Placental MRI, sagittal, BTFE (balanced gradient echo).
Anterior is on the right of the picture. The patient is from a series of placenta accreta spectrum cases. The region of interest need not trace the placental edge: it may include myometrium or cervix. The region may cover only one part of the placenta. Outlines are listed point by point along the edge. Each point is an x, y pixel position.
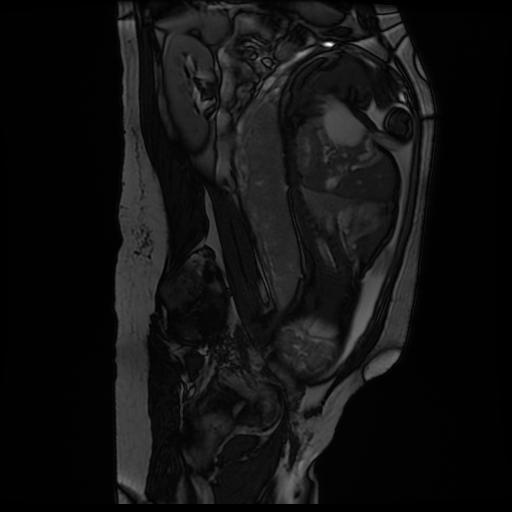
The placenta accreta region of interest fills about 3% of the picture.
Position of the placenta accreta region of interest: outline 270,72 236,130 235,173 243,212 278,308 289,300 297,262 280,187.